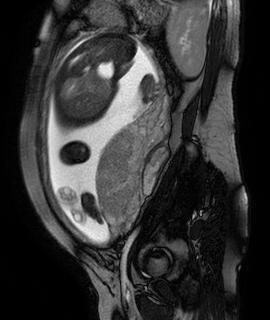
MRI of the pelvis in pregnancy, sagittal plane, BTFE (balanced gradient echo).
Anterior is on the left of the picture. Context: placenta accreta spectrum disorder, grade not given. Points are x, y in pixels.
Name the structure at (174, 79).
Maternal bowel.
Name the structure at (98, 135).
Amniotic fluid.
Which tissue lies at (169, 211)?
Iliopsoas muscle.
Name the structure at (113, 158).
Placenta.
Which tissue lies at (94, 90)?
Fetal trunk.